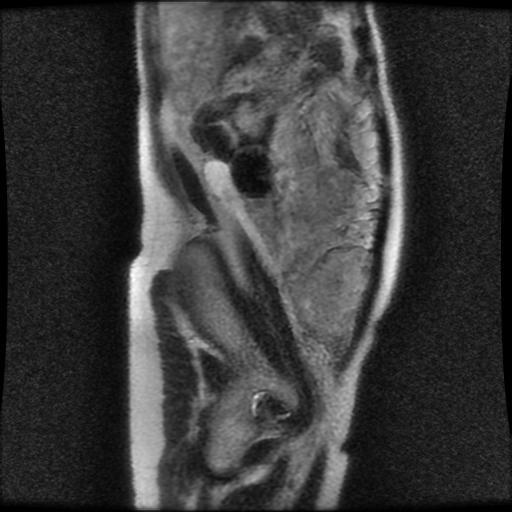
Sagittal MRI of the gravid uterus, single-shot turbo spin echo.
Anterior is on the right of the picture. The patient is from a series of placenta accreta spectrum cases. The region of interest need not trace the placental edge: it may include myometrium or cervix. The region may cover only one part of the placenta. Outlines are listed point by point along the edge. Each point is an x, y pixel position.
Position of the placental region of interest: outline 295,117 276,134 276,153 292,184 283,279 308,330 341,351 351,339 369,269 366,250 340,235 358,186 324,170 312,136.
Measurements: From top to bottom the region covers roughly 45% of the picture.